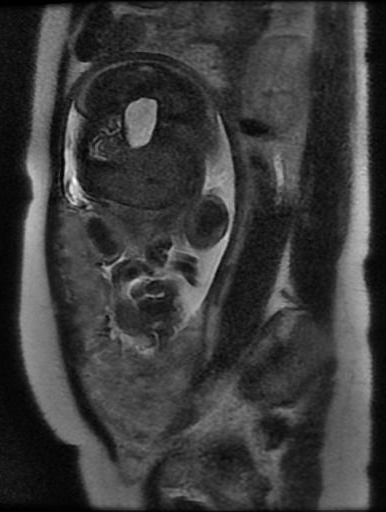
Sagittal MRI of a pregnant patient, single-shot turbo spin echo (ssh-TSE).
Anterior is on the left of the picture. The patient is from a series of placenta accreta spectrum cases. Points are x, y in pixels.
Position of the maternal bowel: (102, 34) and (155, 40).
Position of the paraspinal muscle: (324, 198) and (313, 268).
Position of the iliopsoas muscle: (253, 272) and (241, 320).
Position of the placenta: (148, 370).
Position of the subcutaneous fat: (63, 409).